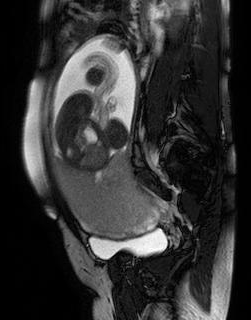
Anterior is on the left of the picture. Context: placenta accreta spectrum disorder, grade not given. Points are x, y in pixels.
Sagittal MRI of a pregnant patient, balanced steady-state free precession.
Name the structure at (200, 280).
Gluteal muscle.
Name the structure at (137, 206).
Placenta.
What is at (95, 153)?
Fetal limb.
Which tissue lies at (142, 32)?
Maternal bowel.
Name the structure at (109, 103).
Umbilical cord.